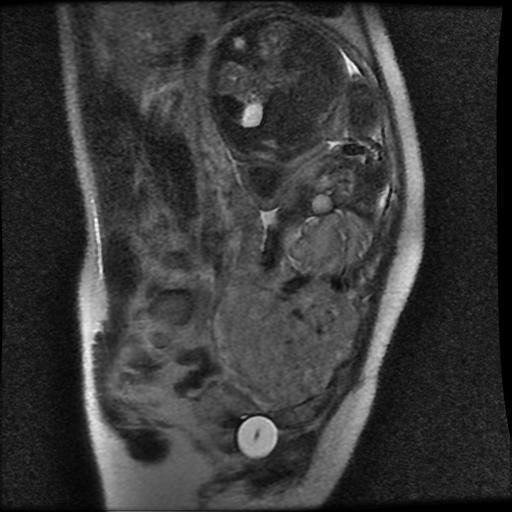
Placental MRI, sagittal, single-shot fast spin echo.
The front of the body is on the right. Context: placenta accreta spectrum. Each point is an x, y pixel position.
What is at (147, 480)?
Subcutaneous fat.
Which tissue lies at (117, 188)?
Paraspinal muscle.
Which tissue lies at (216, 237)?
Myometrium.
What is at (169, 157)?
Iliopsoas muscle.